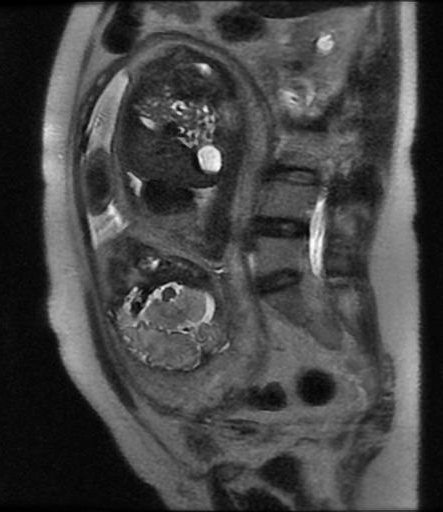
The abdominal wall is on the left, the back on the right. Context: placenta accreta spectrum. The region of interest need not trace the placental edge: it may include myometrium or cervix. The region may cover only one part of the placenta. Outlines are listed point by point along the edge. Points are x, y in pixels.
Sagittal MRI of a pregnant patient, single-shot turbo spin echo.
Placental region of interest: outline (242, 67) (266, 105) (272, 132) (268, 174) (243, 228) (245, 263) (263, 325) (262, 360) (248, 387) (228, 408) (197, 417) (149, 403) (125, 375) (103, 318) (122, 350) (136, 364) (156, 373) (192, 375) (229, 348) (236, 334) (230, 263) (248, 160).
The region fills about 5% of the picture. It spans about 70% of the picture's height.